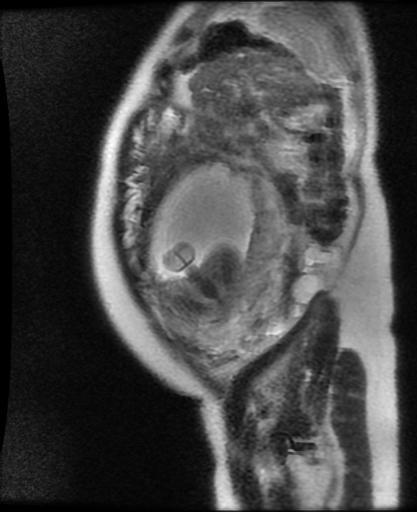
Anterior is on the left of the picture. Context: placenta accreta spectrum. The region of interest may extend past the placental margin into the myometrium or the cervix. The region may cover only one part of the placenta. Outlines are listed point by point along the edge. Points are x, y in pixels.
MRI of the pelvis in pregnancy, sagittal plane, single-shot TSE, slices from one side toward the other.
Image 1: placenta accreta region of interest, outline 262,182 269,184 280,202 290,230 289,257 279,300 245,350 225,356 206,356 180,338 156,312 147,287 149,284 165,303 184,315 220,319 230,311 242,294 249,272 249,256 259,212 258,184.
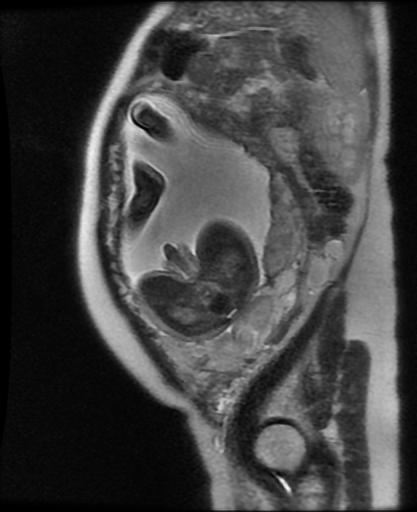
Image 2: region of interest, outline 198,102 237,117 265,144 297,189 307,230 305,264 289,328 252,361 217,405 192,393 143,325 161,336 203,345 230,336 245,307 270,284 263,253 275,213 269,196 270,174 238,138 193,111.
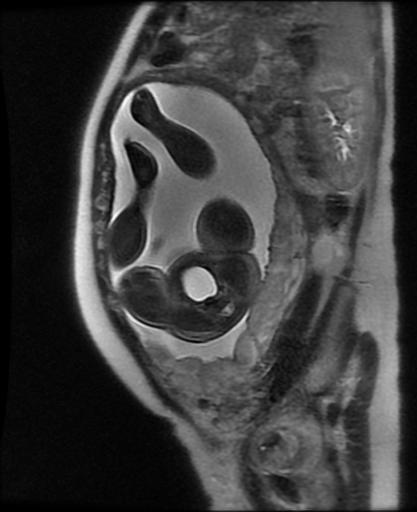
Image 3: region of interest, outline 281,170 305,228 303,268 275,332 259,396 240,419 221,428 198,418 163,385 143,345 159,344 177,359 197,355 208,364 236,358 266,278.
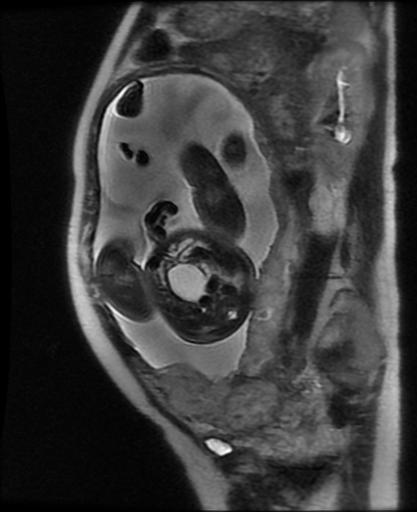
Image 4: region of interest, outline 274,170 288,192 300,237 282,333 285,400 277,419 249,434 201,427 161,403 148,388 143,369 185,365 216,385 237,374 253,318 258,278 270,248 281,235 271,188.
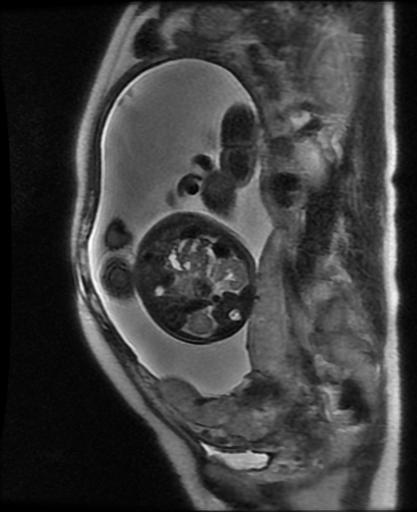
Image 5: region of interest, outline 278,230 285,297 294,336 305,355 308,398 319,406 330,426 321,457 217,449 190,435 147,387 167,379 206,400 226,398 240,387 253,365 250,342 259,279.
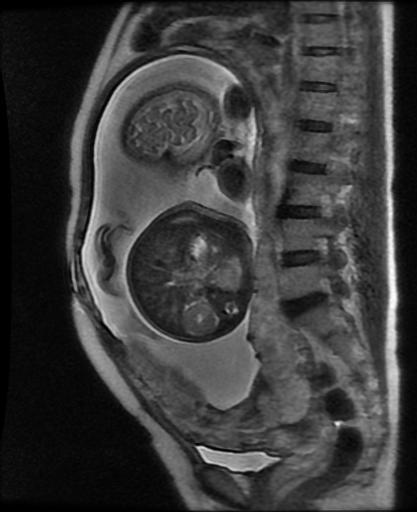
Image 6: region of interest, outline 260,138 266,138 263,231 277,308 289,330 308,349 308,376 335,427 332,440 309,450 223,452 186,440 163,417 120,347 121,341 138,341 159,366 173,368 214,410 238,412 249,398 263,366 251,334 259,248 253,161.
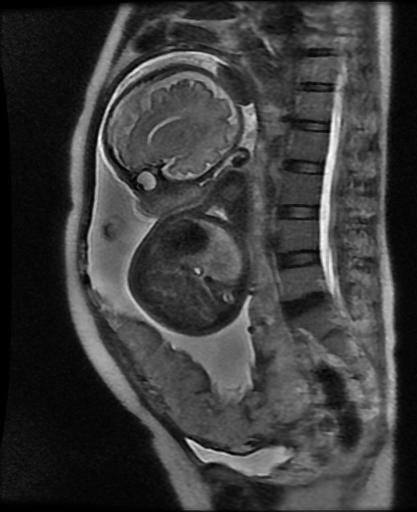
Image 7: region of interest, outline 263,133 269,180 268,267 284,322 305,355 315,401 310,427 295,438 239,455 206,447 172,424 100,325 88,294 97,304 150,325 169,349 187,354 216,398 246,398 257,364 249,317 254,297 249,201.
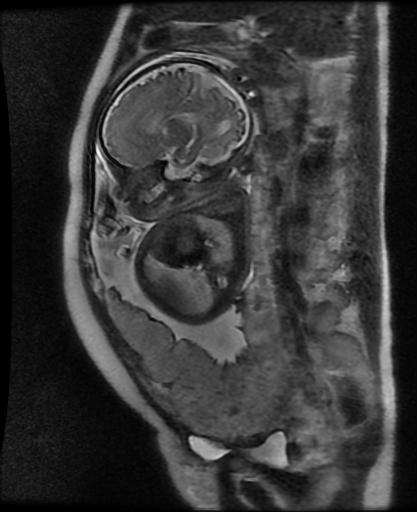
Image 8: region of interest, outline 265,149 271,241 296,375 283,420 266,442 243,448 197,432 165,406 118,336 105,295 106,283 123,303 144,306 174,345 200,347 215,364 234,367 250,345 244,302 255,274 253,168.
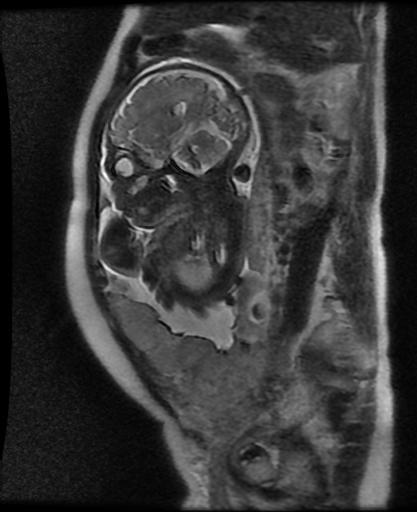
Image 9: region of interest, outline 266,143 277,328 254,416 214,435 194,427 155,382 106,294 147,305 171,334 225,354 234,338 241,282 251,268 249,217.
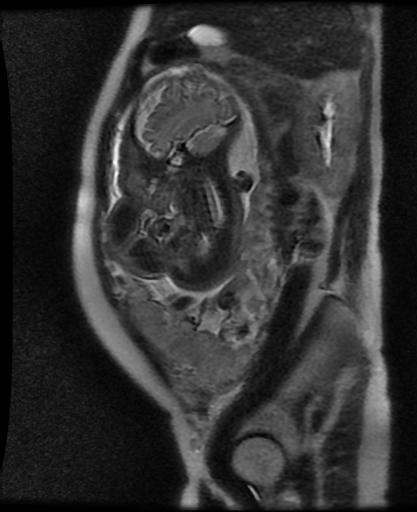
Image 10: region of interest, outline 270,172 280,282 264,326 234,381 210,395 186,386 121,311 114,268 137,280 150,301 167,305 182,326 222,336 228,314 226,290 240,280 246,225 254,211 256,191.
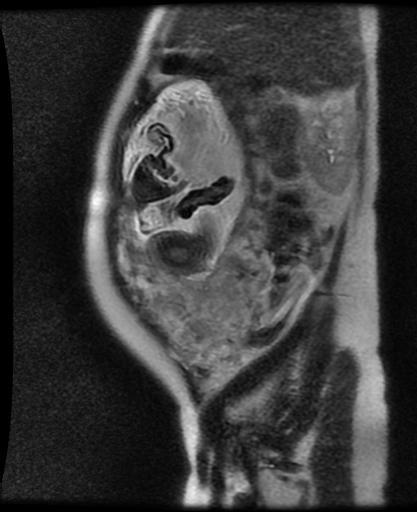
Image 11: region of interest, outline 258,184 267,256 262,301 226,359 195,359 139,316 124,287 120,253 129,234 167,273 194,286 223,257.